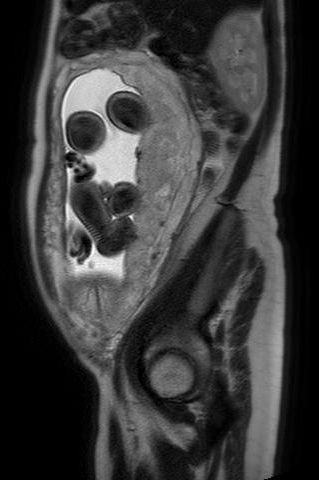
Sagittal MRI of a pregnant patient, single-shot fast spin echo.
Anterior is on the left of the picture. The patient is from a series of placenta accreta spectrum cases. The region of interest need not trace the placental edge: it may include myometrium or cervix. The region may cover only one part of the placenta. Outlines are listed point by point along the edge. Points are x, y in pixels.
The placental region of interest takes up about 7% of the picture's area.
Placental region of interest: outline 137,48 163,62 182,83 201,155 155,279 127,316 124,267 137,227 139,172 152,136 153,105 120,80 111,62.